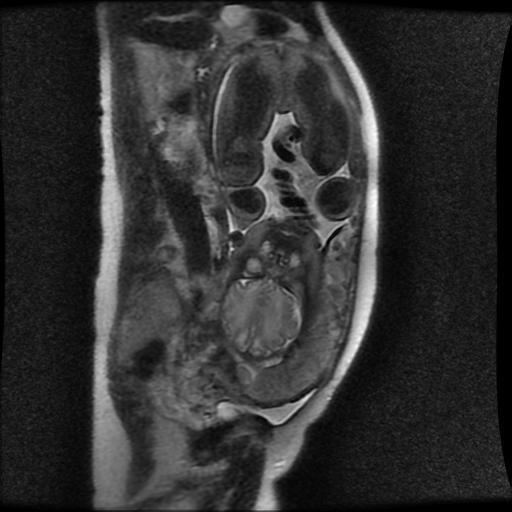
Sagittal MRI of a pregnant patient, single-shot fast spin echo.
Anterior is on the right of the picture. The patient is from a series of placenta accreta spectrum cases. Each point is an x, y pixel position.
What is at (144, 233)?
Paraspinal muscle.
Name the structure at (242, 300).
Fetal brain.
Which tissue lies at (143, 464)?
Gluteal muscle.
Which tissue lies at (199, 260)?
Iliopsoas muscle.
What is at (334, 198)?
Fetal limb.